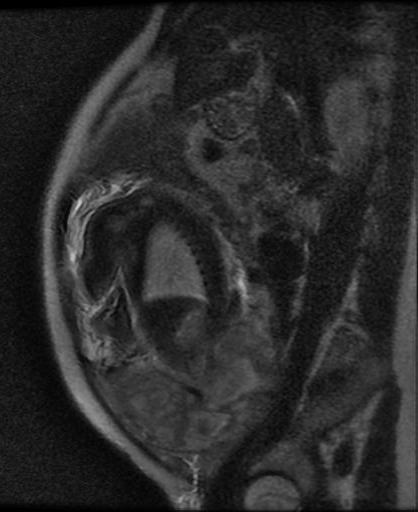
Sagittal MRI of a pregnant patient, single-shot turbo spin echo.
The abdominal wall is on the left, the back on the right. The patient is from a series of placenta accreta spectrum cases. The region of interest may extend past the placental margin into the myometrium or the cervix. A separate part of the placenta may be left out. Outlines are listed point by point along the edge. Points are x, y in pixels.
At its thickest the placental region of interest measures about 40% of its long extent. It takes up about 7% of the picture's area.
Position of the placental region of interest: outline 266,300 279,377 240,433 212,453 188,458 154,448 119,422 91,363 123,373 151,362 171,377 191,379 209,364 220,337.